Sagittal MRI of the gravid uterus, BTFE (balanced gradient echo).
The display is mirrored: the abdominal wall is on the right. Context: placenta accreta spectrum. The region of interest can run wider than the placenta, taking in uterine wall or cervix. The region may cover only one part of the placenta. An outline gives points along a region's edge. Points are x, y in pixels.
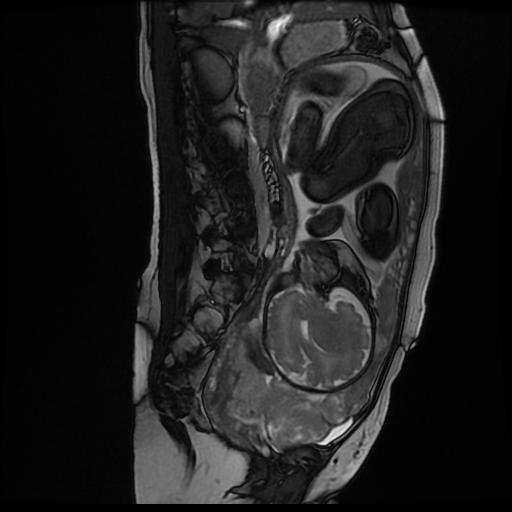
{"placental region of interest": "outline (395, 266) (380, 283) (380, 324) (369, 369) (355, 387) (324, 401) (306, 399) (275, 377) (256, 325) (257, 287) (237, 310) (200, 387) (215, 430) (246, 448) (282, 449) (283, 443) (322, 440) (364, 405) (393, 334)"}
The region fills about 5% of the picture.